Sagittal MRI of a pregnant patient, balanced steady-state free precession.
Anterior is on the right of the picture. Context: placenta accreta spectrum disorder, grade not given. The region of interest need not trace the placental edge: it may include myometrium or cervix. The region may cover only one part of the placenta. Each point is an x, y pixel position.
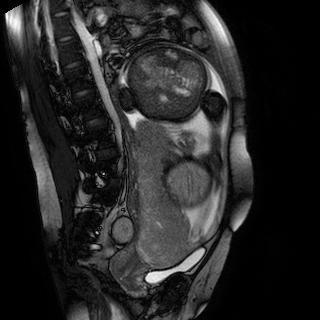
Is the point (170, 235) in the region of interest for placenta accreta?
Yes.
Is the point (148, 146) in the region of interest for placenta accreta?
Yes.
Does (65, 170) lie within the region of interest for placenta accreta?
No.